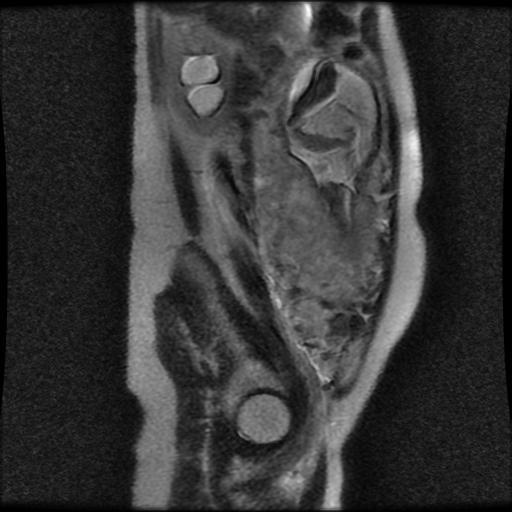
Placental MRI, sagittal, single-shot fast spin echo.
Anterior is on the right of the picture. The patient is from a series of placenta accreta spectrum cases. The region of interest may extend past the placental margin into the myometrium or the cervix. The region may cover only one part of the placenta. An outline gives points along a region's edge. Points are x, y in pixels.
Region of interest for placenta accreta: outline 290,59 254,106 265,258 290,324 315,337 357,311 369,312 382,289 390,180 381,148 362,176 350,235 336,231 284,136.
The region spans about 55% of the picture's height.